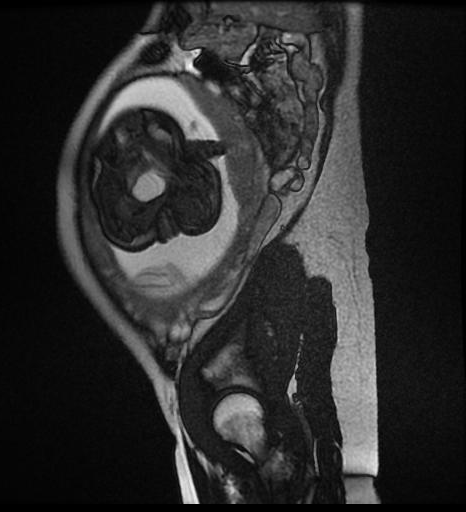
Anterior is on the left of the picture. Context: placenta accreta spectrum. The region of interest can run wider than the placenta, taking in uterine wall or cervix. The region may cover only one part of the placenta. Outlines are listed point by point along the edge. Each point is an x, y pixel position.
Placental MRI, sagittal, balanced turbo field echo.
Position of the placental region of interest: outline (185, 73) (212, 85) (246, 120) (262, 148) (266, 191) (280, 202) (277, 217) (229, 298) (219, 309) (195, 319) (184, 339) (160, 345) (154, 334) (133, 321) (117, 300) (82, 240) (81, 157) (94, 130) (89, 198) (119, 273) (132, 290) (149, 298) (162, 299) (182, 295) (205, 281) (219, 265) (237, 231) (238, 198) (232, 186) (226, 145) (193, 95).
Measurements: The region spans about 55% of the picture's height.